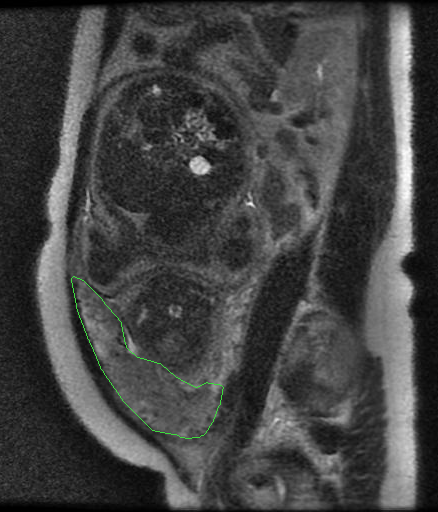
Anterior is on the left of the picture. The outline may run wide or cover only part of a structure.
Sagittal MRI of the gravid uterus, single-shot fast spin echo, with an outline drawn in.
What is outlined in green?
The placenta accreta region of interest. It fills about 3% of the picture. At its thickest the region measures about 25% of its long extent.